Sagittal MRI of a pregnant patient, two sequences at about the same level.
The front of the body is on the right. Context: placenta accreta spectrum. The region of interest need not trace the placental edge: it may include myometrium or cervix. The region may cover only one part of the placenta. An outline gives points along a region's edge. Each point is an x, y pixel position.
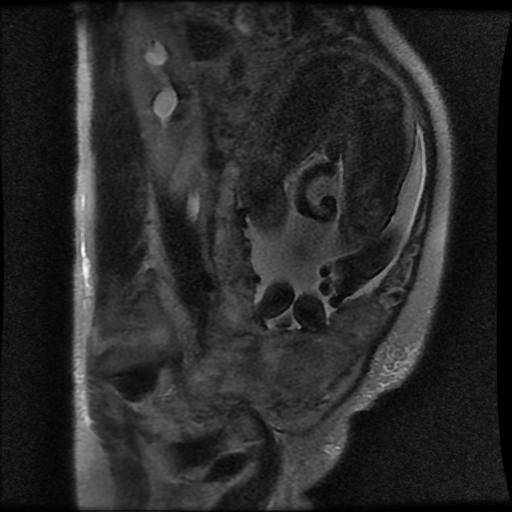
Image 1, single-shot turbo spin echo: placental region of interest, outline 228,165 212,214 217,274 212,321 202,351 185,372 183,394 190,414 216,405 239,407 275,420 297,419 313,411 352,366 380,328 401,282 391,279 372,296 346,305 324,328 272,330 263,325 247,281.
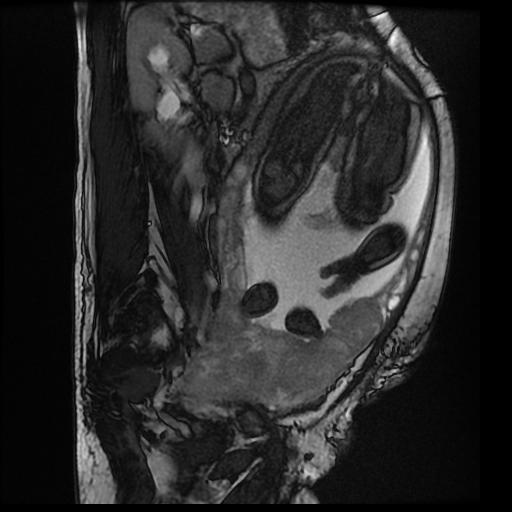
Image 2, balanced steady-state free precession: region of interest, outline 219,276 190,362 161,395 197,414 221,415 240,397 291,414 318,408 382,323 382,306 367,294 335,312 317,338 256,327 238,312 237,294.